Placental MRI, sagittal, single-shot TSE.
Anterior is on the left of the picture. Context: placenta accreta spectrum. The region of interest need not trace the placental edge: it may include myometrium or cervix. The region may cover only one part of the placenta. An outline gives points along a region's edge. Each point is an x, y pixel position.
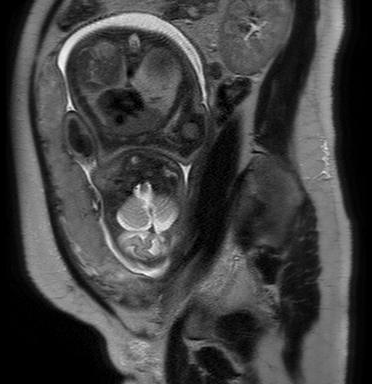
Position of the placental region of interest: outline 54,50 63,82 64,153 90,189 103,241 127,271 149,279 153,288 149,299 130,302 105,289 76,261 55,215 34,119 39,74.
At its thickest the region measures about 15% of its long extent. It spans about 65% of the picture's height.